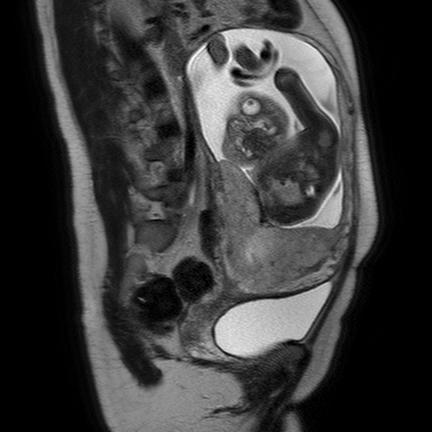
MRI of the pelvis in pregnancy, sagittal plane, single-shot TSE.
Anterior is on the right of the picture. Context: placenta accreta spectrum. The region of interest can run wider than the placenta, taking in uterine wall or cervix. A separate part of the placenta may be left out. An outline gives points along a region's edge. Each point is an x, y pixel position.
Measurements: The placenta accreta region of interest spans about 40% of the picture's height.
Position of the placenta accreta region of interest: outline 226,161 208,164 217,280 182,314 185,331 199,336 232,306 302,292 326,281 351,246 350,196 335,228 270,229 262,221 256,188.